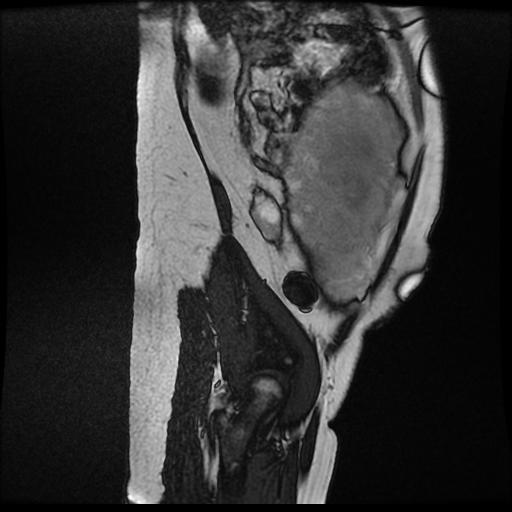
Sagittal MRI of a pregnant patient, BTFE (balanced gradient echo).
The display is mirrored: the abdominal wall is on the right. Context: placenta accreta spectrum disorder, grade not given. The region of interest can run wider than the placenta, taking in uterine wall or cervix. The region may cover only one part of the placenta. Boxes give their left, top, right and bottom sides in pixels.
Position of the placenta accreta region of interest: box left=285, top=73, right=408, bottom=305.
The region takes up about 8% of the picture's area.